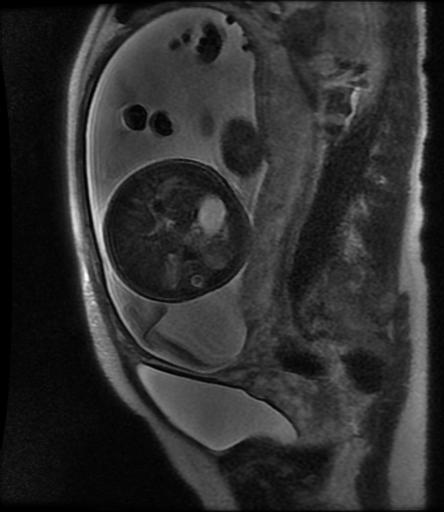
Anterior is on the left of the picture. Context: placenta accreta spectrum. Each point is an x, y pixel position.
Sagittal MRI of the gravid uterus, single-shot turbo spin echo (ssh-TSE).
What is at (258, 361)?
Myometrium.
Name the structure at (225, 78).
Amniotic fluid.
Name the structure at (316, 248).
Iliopsoas muscle.
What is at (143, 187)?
Fetal brain.
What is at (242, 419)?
Maternal bladder.